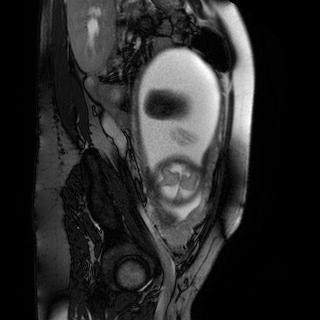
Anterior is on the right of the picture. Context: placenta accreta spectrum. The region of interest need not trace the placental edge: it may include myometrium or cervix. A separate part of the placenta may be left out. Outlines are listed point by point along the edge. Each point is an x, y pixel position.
MRI of the pelvis in pregnancy, sagittal plane, balanced steady-state free precession, slices from one side toward the other.
Image 1: region of interest for placenta accreta, outline (152, 202) (151, 212) (156, 226) (165, 240) (176, 246) (187, 239) (192, 234) (195, 226) (204, 220) (207, 205) (199, 207) (176, 224) (163, 213) (156, 203).
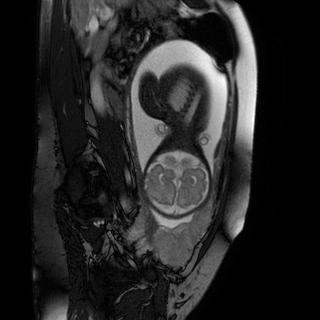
Image 2: region of interest, outline (212, 187) (212, 194) (196, 216) (174, 228) (159, 227) (143, 205) (131, 232) (141, 250) (154, 249) (179, 265) (189, 255) (208, 223) (213, 200).
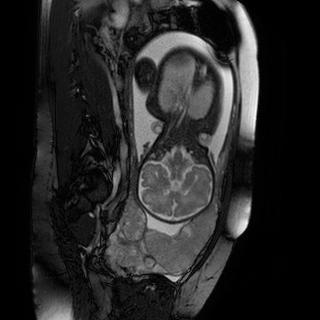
Image 3: region of interest, outline (223, 155) (217, 163) (213, 198) (206, 210) (172, 236) (146, 227) (145, 214) (132, 188) (110, 241) (109, 256) (117, 267) (170, 274) (190, 269) (215, 225).
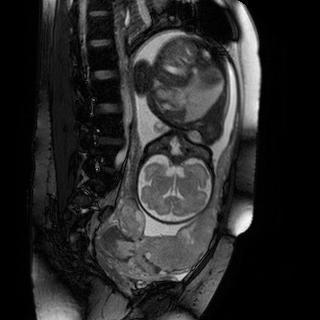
Image 4: region of interest, outline (134, 124) (119, 199) (97, 235) (99, 257) (105, 265) (122, 275) (153, 276) (193, 269) (207, 251) (214, 232) (215, 214) (230, 144) (223, 150) (210, 204) (199, 217) (181, 228) (175, 237) (144, 238) (143, 219) (135, 198) (134, 172) (138, 138).
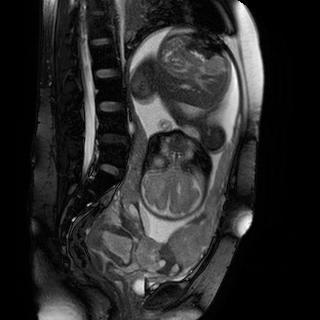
Image 5: region of interest, outline (139, 125) (118, 189) (84, 239) (98, 271) (110, 276) (128, 280) (179, 278) (207, 249) (220, 208) (230, 143) (219, 161) (203, 214) (162, 245) (149, 239) (141, 227) (139, 180) (145, 134).
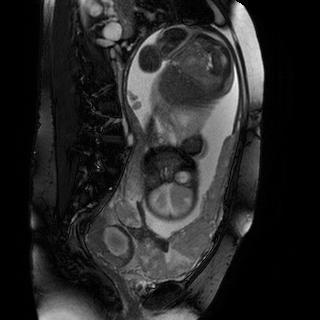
Image 6: region of interest, outline (128, 107) (136, 136) (134, 149) (112, 195) (92, 224) (89, 249) (125, 276) (132, 273) (154, 279) (178, 275) (189, 271) (211, 244) (235, 136) (226, 139) (201, 218) (162, 239) (149, 231) (141, 215) (139, 164) (143, 138).
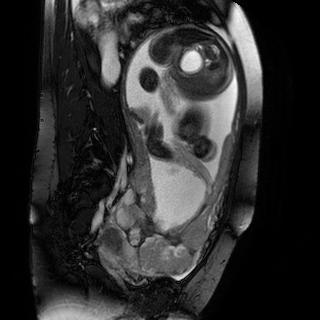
Image 7: region of interest, outline (121, 101) (123, 128) (135, 159) (129, 182) (114, 202) (104, 223) (100, 250) (115, 268) (144, 272) (185, 272) (198, 263) (200, 248) (220, 212) (227, 161) (234, 138) (230, 131) (211, 183) (190, 218) (174, 233) (162, 232) (151, 221) (154, 206) (152, 180) (144, 145) (136, 125).
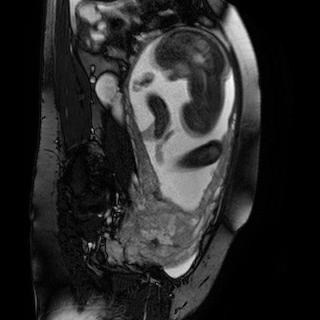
Image 8: region of interest, outline (131, 116) (139, 164) (139, 184) (135, 200) (114, 235) (112, 248) (118, 259) (149, 261) (165, 267) (178, 264) (197, 247) (208, 224) (226, 172) (231, 133) (230, 130) (225, 138) (221, 158) (204, 196) (194, 209) (185, 211) (160, 193) (155, 173).
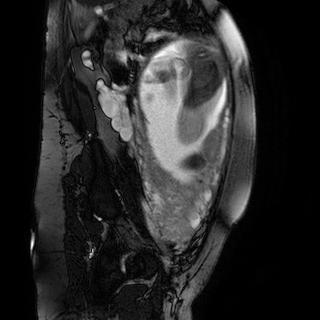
Image 9: region of interest, outline (136, 98) (136, 156) (146, 187) (144, 205) (147, 216) (159, 237) (183, 245) (193, 234) (205, 212) (222, 163) (229, 124) (227, 107) (206, 135) (203, 148) (205, 162) (202, 168) (192, 180) (177, 183) (170, 171) (153, 155).